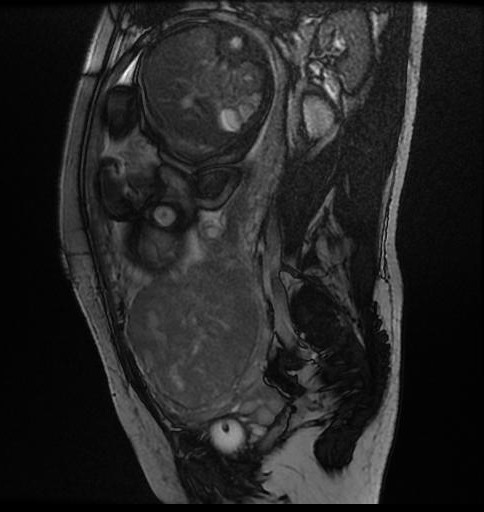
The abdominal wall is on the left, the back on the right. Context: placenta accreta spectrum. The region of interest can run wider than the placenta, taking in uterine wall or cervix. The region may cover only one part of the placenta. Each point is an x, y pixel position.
MRI of the pelvis in pregnancy, sagittal plane.
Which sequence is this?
Balanced turbo field echo.
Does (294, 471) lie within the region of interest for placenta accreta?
No, it is outside.
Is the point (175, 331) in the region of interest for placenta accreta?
Yes.
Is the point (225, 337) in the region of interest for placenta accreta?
Yes.